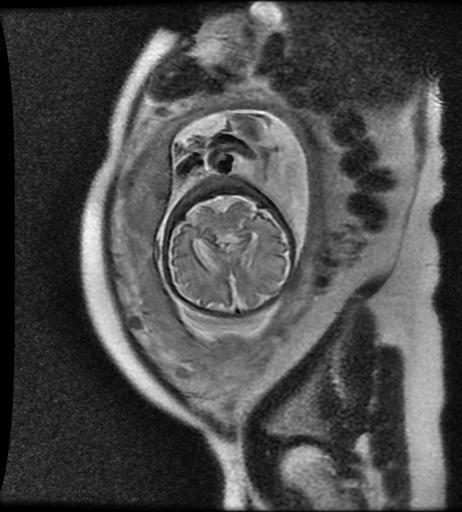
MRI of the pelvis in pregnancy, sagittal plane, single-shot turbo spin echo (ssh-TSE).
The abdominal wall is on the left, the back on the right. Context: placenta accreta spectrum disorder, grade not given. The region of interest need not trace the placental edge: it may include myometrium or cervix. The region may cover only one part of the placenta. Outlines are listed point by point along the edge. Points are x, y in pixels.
The placental region of interest fills about 6% of the picture. It is at most about 20% as thick as it is long.
Placental region of interest: outline 162,140 168,143 170,176 154,235 154,265 165,291 189,332 217,342 240,333 264,348 256,380 225,395 183,386 142,346 125,318 112,268 111,205.